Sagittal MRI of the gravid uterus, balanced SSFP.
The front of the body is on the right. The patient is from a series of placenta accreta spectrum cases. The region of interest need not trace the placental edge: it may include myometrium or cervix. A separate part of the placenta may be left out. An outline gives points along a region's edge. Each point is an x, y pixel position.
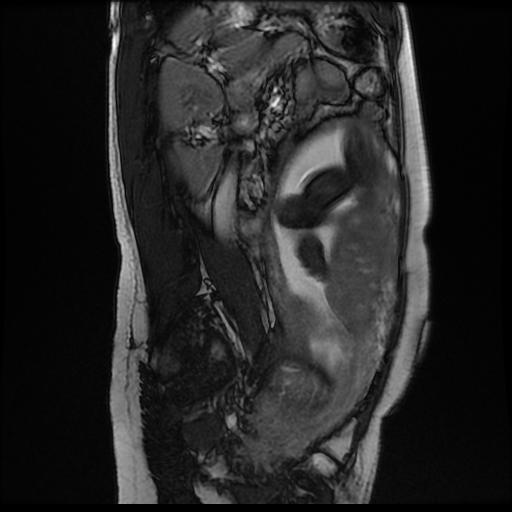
Position of the placental region of interest: outline (371, 194) (339, 231) (331, 259) (330, 290) (336, 313) (350, 335) (342, 389) (330, 413) (312, 420) (294, 420) (259, 398) (259, 422) (279, 438) (313, 435) (334, 427) (373, 387) (395, 295) (399, 244) (394, 226).
- The region takes up about 4% of the picture's area.
- It spans about 50% of the picture's height.